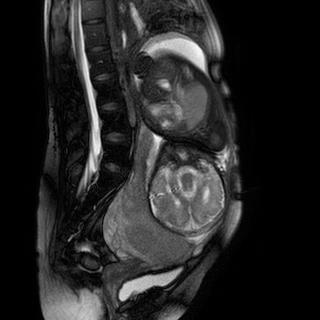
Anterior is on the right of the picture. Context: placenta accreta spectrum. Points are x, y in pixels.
MRI of the pelvis in pregnancy, sagittal plane, balanced turbo field echo.
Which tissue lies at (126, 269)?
Cervix.
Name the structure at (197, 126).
Fetal trunk.
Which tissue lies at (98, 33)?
Maternal vertebral body.
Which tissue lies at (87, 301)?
Gluteal muscle.
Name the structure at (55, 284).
Subcutaneous fat.